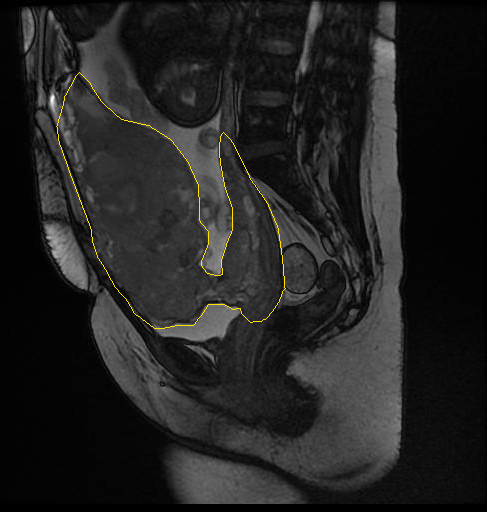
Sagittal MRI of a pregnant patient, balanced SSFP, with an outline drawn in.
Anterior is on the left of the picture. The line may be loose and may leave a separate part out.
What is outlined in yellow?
The placental region of interest. It takes up about 12% of the picture's area.